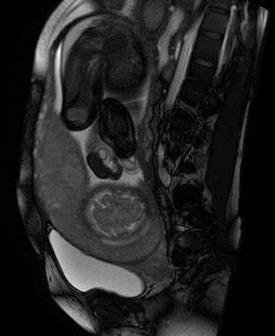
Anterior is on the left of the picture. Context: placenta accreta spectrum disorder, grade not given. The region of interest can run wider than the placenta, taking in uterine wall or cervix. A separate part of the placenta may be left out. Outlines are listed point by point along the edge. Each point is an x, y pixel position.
MRI of the pelvis in pregnancy, sagittal plane, BTFE (balanced gradient echo).
Placenta accreta region of interest: outline (49, 110) (74, 140) (84, 163) (85, 187) (78, 202) (78, 219) (91, 237) (104, 245) (139, 240) (149, 230) (151, 187) (162, 234) (154, 251) (141, 261) (116, 263) (93, 256) (58, 232) (41, 208) (34, 180) (36, 129).
Measurements: From top to bottom the region covers roughly 45% of the picture.